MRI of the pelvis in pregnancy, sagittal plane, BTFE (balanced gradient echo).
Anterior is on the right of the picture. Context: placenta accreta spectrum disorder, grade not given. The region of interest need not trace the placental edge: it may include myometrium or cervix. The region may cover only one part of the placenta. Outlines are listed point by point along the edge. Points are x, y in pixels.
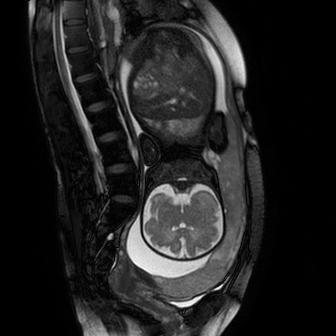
Position of the region of interest for placenta accreta: outline (231, 88) (227, 148) (223, 160) (223, 186) (228, 215) (225, 239) (203, 265) (171, 279) (139, 274) (123, 258) (113, 273) (113, 286) (118, 293) (129, 298) (156, 296) (164, 300) (189, 299) (214, 288) (233, 265) (244, 236) (246, 201) (240, 125).
The region is at most about 10% as thick as it is long.